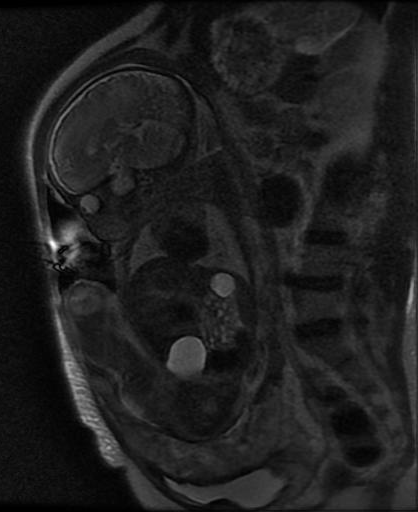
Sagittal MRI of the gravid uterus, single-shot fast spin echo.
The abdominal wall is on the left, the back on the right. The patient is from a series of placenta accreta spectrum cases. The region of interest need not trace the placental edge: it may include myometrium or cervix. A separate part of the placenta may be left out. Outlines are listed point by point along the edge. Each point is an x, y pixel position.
Position of the region of interest for placenta accreta: outline 275,327 326,439 308,467 266,467 222,484 178,484 122,440 92,398 84,357 104,375 127,420 183,440 231,437 245,424 270,367.
- From top to bottom the region covers roughly 30% of the picture.
- It fills about 6% of the picture.